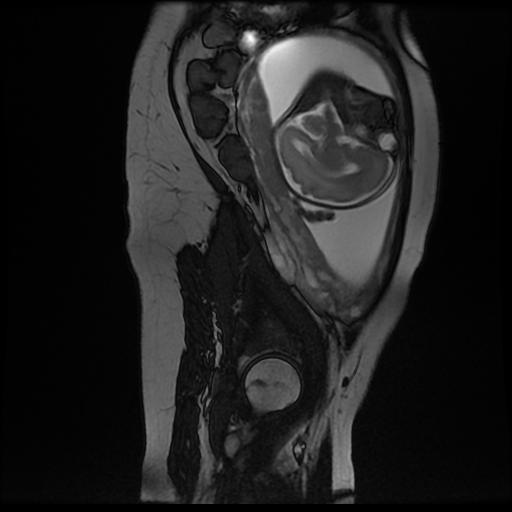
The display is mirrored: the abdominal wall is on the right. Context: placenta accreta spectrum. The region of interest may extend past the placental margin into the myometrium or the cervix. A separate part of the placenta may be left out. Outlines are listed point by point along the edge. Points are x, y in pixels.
MRI of the pelvis in pregnancy, sagittal plane, balanced turbo field echo, slices from one side toward the other.
Image 1: placenta accreta region of interest, outline (255, 75) (239, 98) (237, 126) (250, 151) (259, 184) (272, 212) (293, 240) (298, 260) (294, 285) (315, 309) (341, 322) (352, 321) (359, 313) (357, 304) (325, 264) (276, 172) (267, 137) (266, 109).
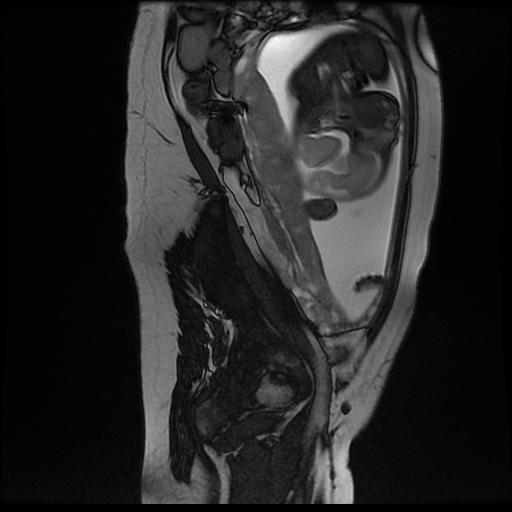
Image 2: region of interest, outline (253, 65) (239, 74) (233, 90) (247, 110) (240, 115) (240, 130) (265, 222) (291, 265) (296, 301) (314, 327) (322, 335) (351, 329) (325, 282) (299, 201) (282, 126).
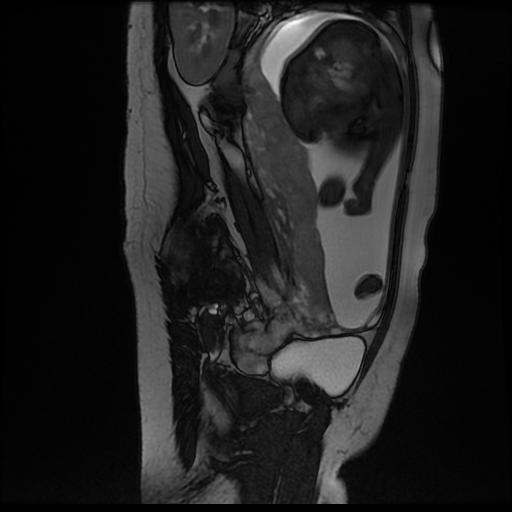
Image 3: region of interest, outline (260, 70) (245, 89) (245, 150) (260, 182) (291, 320) (306, 337) (338, 335) (344, 332) (327, 304) (304, 151).
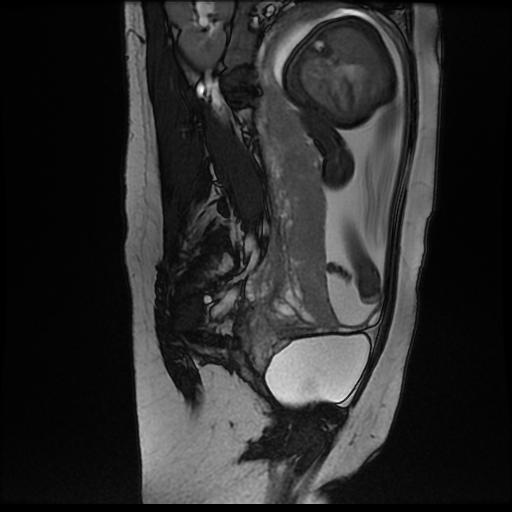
Image 4: region of interest, outline (273, 92) (261, 96) (254, 117) (282, 252) (267, 315) (279, 338) (336, 333) (325, 283) (326, 201) (319, 170) (292, 107).
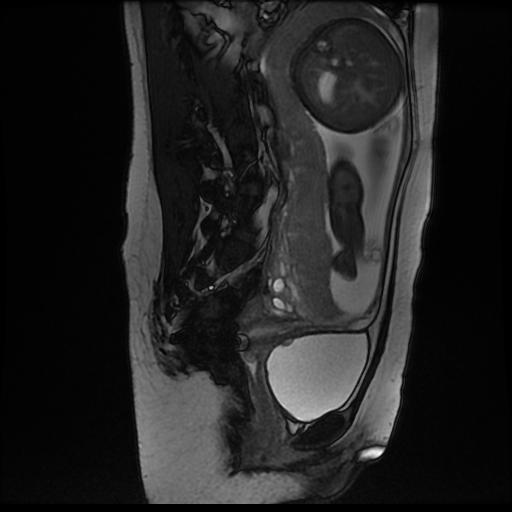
Image 5: region of interest, outline (271, 67) (266, 88) (277, 120) (281, 187) (262, 285) (237, 321) (255, 346) (348, 330) (328, 289) (323, 148) (281, 69).
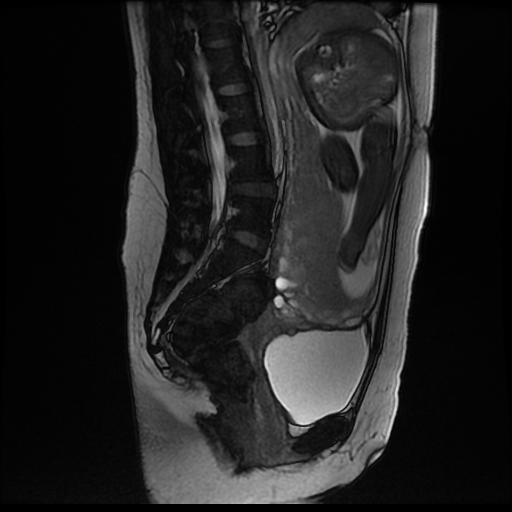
Image 6: region of interest, outline (282, 98) (278, 104) (286, 186) (269, 257) (271, 277) (275, 289) (312, 323) (347, 329) (359, 324) (370, 307) (346, 297) (334, 275) (342, 200) (316, 159) (319, 141) (315, 129) (304, 112).
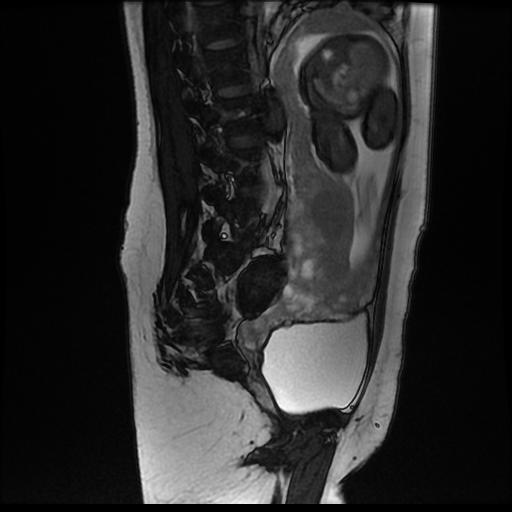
Image 7: region of interest, outline (284, 37) (275, 46) (270, 62) (271, 80) (287, 113) (288, 234) (283, 247) (288, 277) (283, 298) (295, 321) (344, 319) (368, 304) (374, 292) (377, 247) (356, 271) (348, 270) (345, 260) (353, 229) (350, 188) (324, 175) (315, 164) (309, 148) (309, 120) (293, 80) (293, 46).
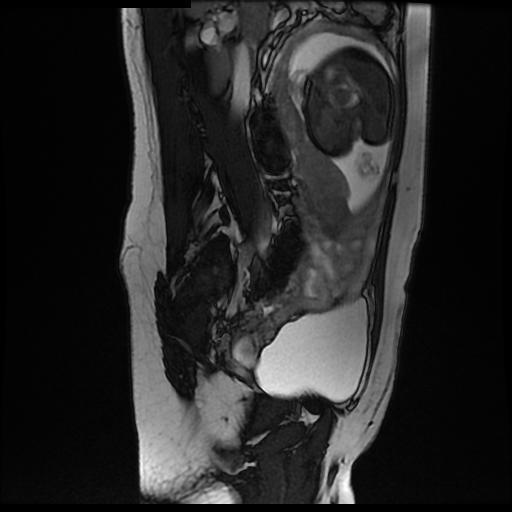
Image 8: region of interest, outline (285, 52) (276, 58) (266, 89) (291, 150) (296, 208) (303, 234) (306, 240) (327, 242) (351, 223) (347, 195) (342, 176) (306, 139) (305, 126) (292, 107) (285, 90).